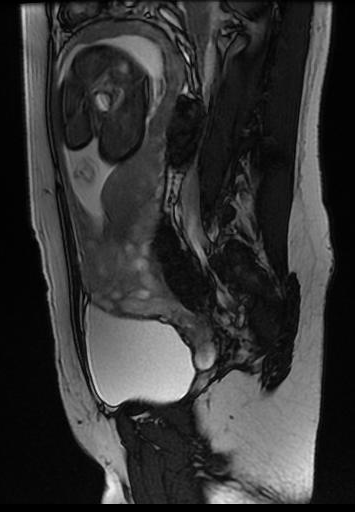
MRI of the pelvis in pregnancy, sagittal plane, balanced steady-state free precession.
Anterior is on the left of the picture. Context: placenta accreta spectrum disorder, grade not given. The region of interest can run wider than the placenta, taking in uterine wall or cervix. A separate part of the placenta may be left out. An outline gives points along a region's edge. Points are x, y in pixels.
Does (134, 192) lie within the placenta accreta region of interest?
Yes, it lies within the region.
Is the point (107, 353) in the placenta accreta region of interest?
No, it lies outside the region.
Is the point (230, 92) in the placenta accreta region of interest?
No.
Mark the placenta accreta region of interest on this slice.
Placenta accreta region of interest: outline (100, 19) (148, 22) (173, 42) (182, 60) (185, 78) (165, 122) (162, 207) (153, 248) (175, 299) (165, 316) (123, 315) (94, 301) (84, 285) (72, 235) (70, 210) (76, 206) (96, 238) (104, 238) (104, 184) (111, 173) (142, 150) (151, 119) (168, 93) (163, 54) (150, 38) (120, 33) (81, 43) (77, 27).